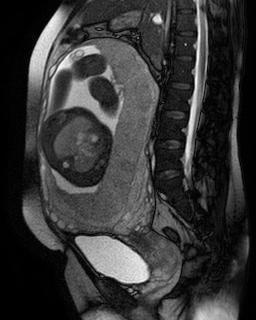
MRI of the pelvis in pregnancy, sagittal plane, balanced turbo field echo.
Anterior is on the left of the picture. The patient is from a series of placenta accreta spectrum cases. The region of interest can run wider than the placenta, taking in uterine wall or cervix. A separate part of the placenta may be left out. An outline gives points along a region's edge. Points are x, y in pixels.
Position of the placenta accreta region of interest: outline 97,37 120,40 138,52 159,87 148,141 152,227 179,251 170,276 156,276 145,259 124,241 101,233 68,232 54,225 48,214 39,173 45,166 56,187 64,192 77,195 99,191 114,150 117,123 124,109 124,86 116,80 113,65 96,43.
At its thickest the region measures about 25% of its long extent. It takes up about 15% of the picture's area.